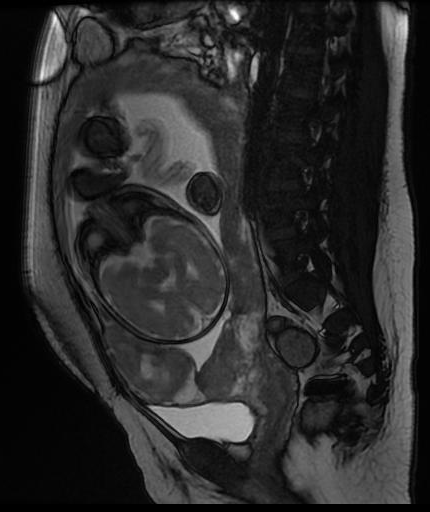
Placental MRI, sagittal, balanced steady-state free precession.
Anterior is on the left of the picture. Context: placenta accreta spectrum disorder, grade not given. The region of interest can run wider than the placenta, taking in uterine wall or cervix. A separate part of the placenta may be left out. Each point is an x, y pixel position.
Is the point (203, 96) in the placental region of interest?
Yes.
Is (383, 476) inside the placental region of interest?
No, it lies outside the region.